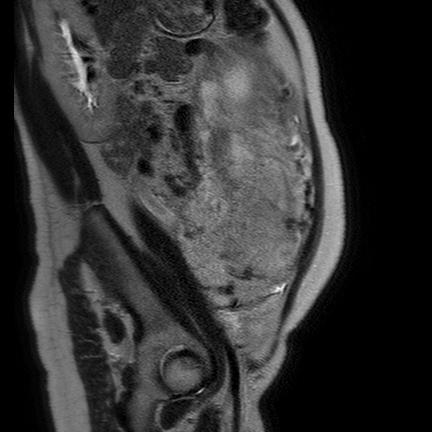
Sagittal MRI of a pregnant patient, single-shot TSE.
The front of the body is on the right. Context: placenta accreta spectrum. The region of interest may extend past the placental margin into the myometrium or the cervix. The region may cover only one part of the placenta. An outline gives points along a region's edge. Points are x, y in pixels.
Placenta accreta region of interest: outline (270, 150) (203, 176) (177, 221) (187, 261) (218, 304) (270, 293) (295, 270) (314, 224) (313, 179) (292, 159).
- The region is at most about 80% as thick as it is long.